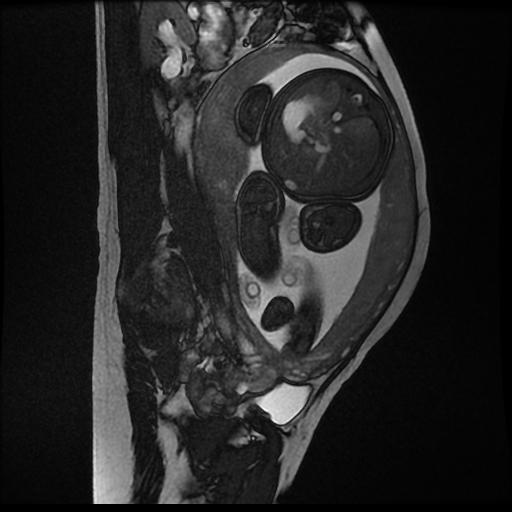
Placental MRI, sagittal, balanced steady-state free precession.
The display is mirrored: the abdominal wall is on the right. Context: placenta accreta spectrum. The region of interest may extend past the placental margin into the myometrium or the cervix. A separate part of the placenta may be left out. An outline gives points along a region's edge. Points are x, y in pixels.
The placenta accreta region of interest fills about 7% of the picture.
Position of the placenta accreta region of interest: outline 290,44 245,57 217,81 197,112 194,151 205,201 222,246 248,374 299,381 339,361 383,308 407,263 415,205 404,139 386,95 377,87 389,111 395,144 376,232 359,284 332,328 303,356 284,358 258,334 239,296 234,200 247,151 232,115 235,101 254,79 301,53.